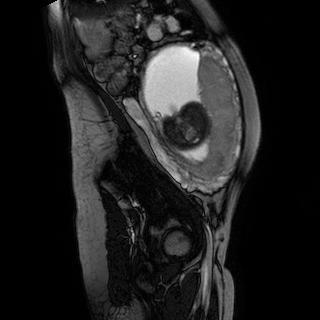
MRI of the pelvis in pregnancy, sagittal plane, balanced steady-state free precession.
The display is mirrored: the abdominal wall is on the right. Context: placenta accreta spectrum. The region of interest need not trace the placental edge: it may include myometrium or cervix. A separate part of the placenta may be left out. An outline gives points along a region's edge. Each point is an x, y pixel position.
- The placental region of interest spans about 45% of the picture's height.
Position of the placental region of interest: outline 217,53 204,55 198,66 200,87 214,121 210,158 196,162 168,152 174,173 188,190 213,190 225,180 239,155 243,128 239,90 229,63.